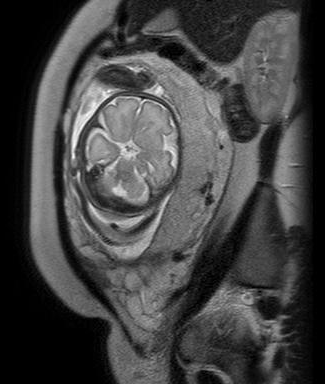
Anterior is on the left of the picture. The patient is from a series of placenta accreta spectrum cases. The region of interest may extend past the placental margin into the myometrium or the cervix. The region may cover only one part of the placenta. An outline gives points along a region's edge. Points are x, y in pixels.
MRI of the pelvis in pregnancy, sagittal plane, single-shot TSE.
Placenta accreta region of interest: outline 146,54 166,58 218,93 224,128 234,142 215,213 199,238 184,287 161,306 142,311 104,284 94,267 137,261 153,240 182,179 181,113 146,66 128,63 131,56.
The region fills about 10% of the picture. It is at most about 20% as thick as it is long.